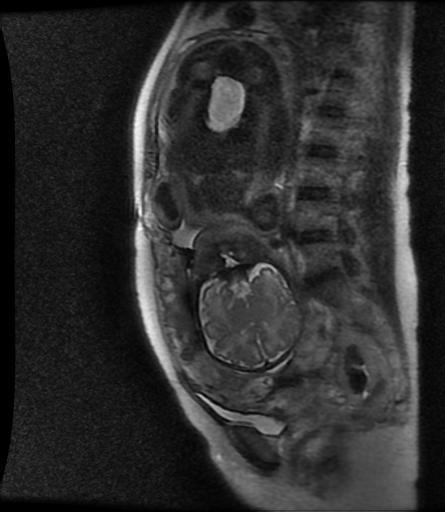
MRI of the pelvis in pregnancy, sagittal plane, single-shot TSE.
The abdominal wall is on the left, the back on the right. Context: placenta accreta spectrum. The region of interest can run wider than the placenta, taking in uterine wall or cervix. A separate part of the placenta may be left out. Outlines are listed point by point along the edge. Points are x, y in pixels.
The placenta accreta region of interest takes up about 6% of the picture's area. From top to bottom the region covers roughly 40% of the picture.
Placenta accreta region of interest: outline 153,225 168,233 181,259 199,342 216,362 238,373 285,366 305,330 297,294 329,314 335,329 334,357 341,374 340,397 329,416 320,421 295,421 237,411 190,387 162,321.